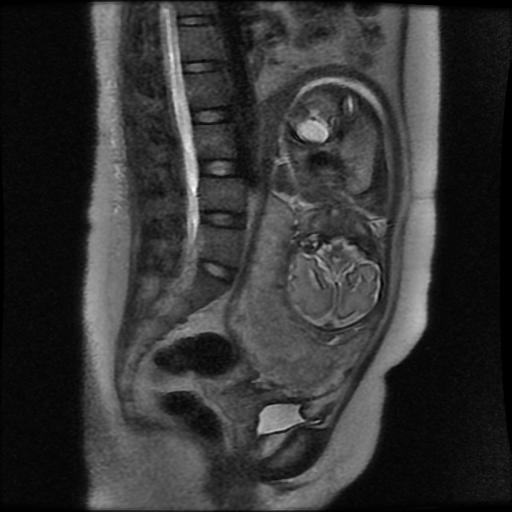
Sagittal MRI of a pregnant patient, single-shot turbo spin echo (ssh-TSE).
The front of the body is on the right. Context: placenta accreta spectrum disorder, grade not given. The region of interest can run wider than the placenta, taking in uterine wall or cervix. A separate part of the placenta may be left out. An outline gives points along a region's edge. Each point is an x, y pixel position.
The placenta accreta region of interest takes up about 5% of the picture's area. From top to bottom the region covers roughly 45% of the picture.
Placenta accreta region of interest: outline 265,191 247,267 230,302 228,323 241,348 240,365 215,378 202,378 205,394 235,419 250,419 271,401 300,401 329,390 366,346 370,332 359,333 345,345 321,347 291,322 282,307 280,279 293,213 286,203.